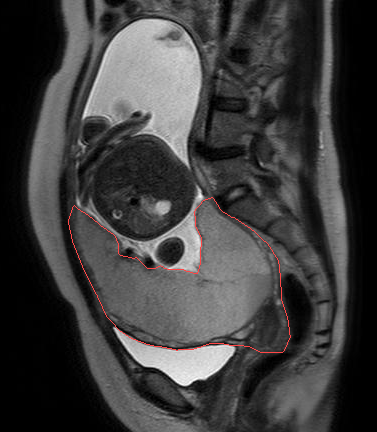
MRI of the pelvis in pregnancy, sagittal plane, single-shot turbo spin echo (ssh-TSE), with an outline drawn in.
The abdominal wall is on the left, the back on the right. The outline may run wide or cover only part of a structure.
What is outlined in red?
The placental region of interest. It fills about 12% of the picture.